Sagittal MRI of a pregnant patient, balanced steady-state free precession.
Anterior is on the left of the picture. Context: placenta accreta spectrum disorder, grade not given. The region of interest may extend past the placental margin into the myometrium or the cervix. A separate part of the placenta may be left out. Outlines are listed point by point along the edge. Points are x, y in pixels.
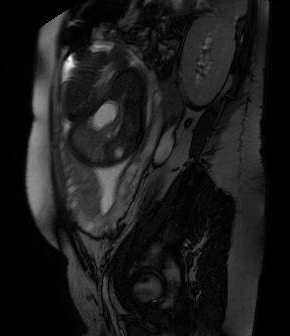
From top to bottom the placenta accreta region of interest covers roughly 25% of the picture.
Placenta accreta region of interest: outline (66, 145) (99, 180) (100, 213) (106, 220) (106, 230) (100, 236) (84, 231) (63, 193) (61, 147).